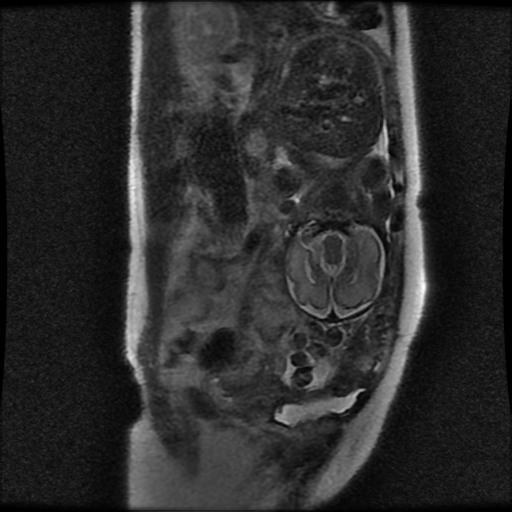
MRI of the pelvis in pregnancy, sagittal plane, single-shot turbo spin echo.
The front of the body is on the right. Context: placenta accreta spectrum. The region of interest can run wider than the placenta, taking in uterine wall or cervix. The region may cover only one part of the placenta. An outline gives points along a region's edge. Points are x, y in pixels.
Position of the region of interest for placenta accreta: outline 271,232 259,248 242,302 240,353 221,371 225,390 240,408 256,409 316,401 364,388 383,352 397,298 393,240 387,241 385,279 374,304 363,315 334,371 315,390 294,394 284,389 279,378 294,309 281,283 278,245.
- The region fills about 5% of the picture.
- It spans about 35% of the picture's height.